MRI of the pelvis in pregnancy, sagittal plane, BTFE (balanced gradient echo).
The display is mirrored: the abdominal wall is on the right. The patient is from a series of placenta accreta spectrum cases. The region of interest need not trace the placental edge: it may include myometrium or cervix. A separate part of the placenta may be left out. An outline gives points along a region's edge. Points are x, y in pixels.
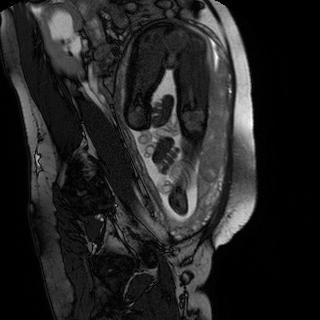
Position of the region of interest for placenta accreta: outline 216,39 219,53 218,70 212,79 208,129 199,169 198,203 187,220 181,223 171,220 169,232 178,240 182,240 202,228 215,212 224,188 228,121 233,100 233,75 227,54 219,40.
- At its thickest the region measures about 15% of its long extent.